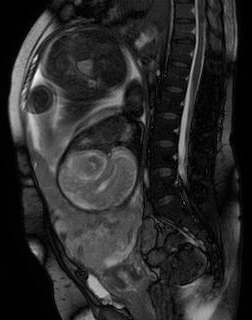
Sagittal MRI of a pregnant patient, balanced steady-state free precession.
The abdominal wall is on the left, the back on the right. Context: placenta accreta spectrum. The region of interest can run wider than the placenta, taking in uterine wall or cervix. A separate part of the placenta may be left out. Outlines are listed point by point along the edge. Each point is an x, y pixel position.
- The placenta accreta region of interest takes up about 9% of the picture's area.
- It spans about 45% of the picture's height.
Placenta accreta region of interest: outline 34,153 44,161 60,195 76,211 119,213 141,186 140,248 149,274 138,289 112,294 91,270 67,258 29,157.